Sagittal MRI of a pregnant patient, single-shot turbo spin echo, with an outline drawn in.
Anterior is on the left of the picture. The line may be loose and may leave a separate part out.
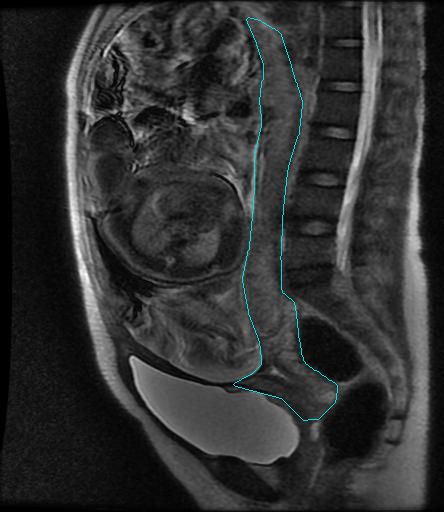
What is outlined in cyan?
The region of interest for placenta accreta. From top to bottom the region covers roughly 80% of the picture. It takes up about 6% of the picture's area.